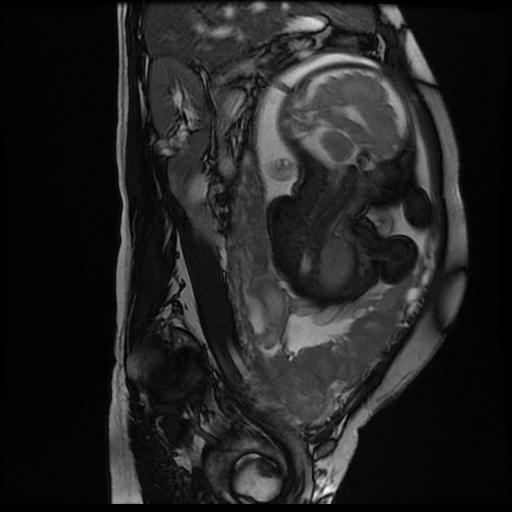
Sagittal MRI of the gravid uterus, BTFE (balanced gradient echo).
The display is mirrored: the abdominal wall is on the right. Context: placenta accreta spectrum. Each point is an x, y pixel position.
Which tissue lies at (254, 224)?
Placenta.
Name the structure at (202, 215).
Maternal kidney.
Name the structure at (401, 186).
Fetal limb.
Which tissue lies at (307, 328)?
Amniotic fluid.
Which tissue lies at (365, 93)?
Fetal brain.